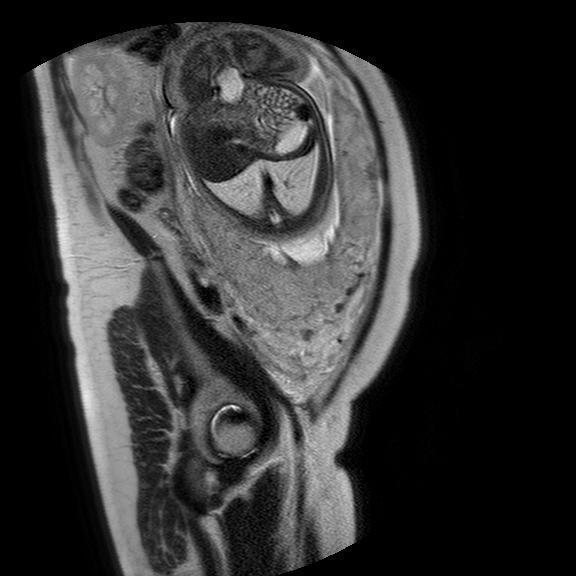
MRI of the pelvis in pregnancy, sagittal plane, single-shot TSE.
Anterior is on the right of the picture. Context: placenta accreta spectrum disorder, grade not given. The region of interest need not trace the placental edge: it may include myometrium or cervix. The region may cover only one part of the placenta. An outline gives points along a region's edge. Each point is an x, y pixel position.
Region of interest for placenta accreta: outline 336,77 341,216 315,266 267,257 204,202 173,155 178,206 196,245 249,342 280,376 316,374 348,342 378,273 384,207 378,137 365,103.
- The region takes up about 7% of the picture's area.